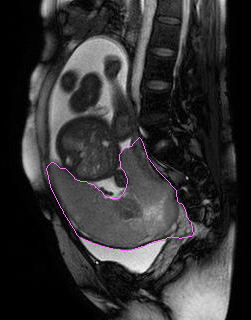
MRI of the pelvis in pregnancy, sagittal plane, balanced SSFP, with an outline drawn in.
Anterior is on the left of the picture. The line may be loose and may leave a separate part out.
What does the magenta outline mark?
The region of interest for placenta accreta. It spans about 35% of the picture's height. It takes up about 10% of the picture's area.